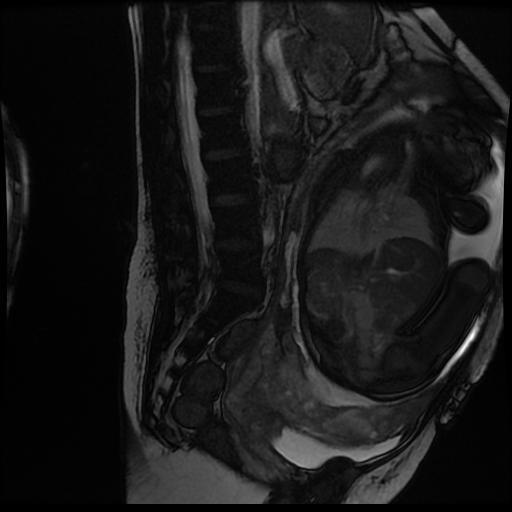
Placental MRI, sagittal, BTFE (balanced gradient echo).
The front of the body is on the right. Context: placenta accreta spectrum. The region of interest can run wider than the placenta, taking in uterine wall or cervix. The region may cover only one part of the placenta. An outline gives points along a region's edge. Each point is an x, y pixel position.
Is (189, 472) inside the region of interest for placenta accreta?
No, it lies outside the region.
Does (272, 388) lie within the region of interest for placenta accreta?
Yes, it is inside.
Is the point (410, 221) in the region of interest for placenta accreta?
No.
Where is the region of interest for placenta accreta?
Region of interest for placenta accreta: outline 286,285 265,311 227,390 230,413 258,432 281,435 282,425 339,450 383,442 416,424 447,382 412,402 395,406 346,410 315,399 291,323 292,294.